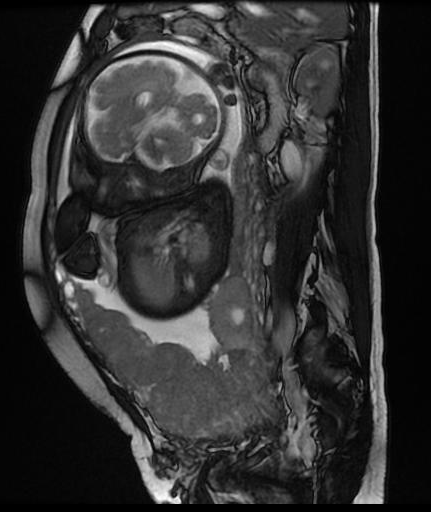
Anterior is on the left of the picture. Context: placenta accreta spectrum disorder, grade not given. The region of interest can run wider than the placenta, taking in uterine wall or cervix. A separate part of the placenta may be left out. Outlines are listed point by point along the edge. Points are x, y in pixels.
Placental MRI, sagittal, balanced SSFP.
The placenta accreta region of interest spans about 60% of the picture's height. It fills about 10% of the picture.
Position of the placenta accreta region of interest: outline (250, 147) (263, 220) (264, 334) (276, 372) (280, 427) (228, 443) (185, 441) (164, 435) (103, 365) (73, 284) (151, 346) (208, 362) (221, 348) (209, 311) (229, 278) (232, 183) (237, 160).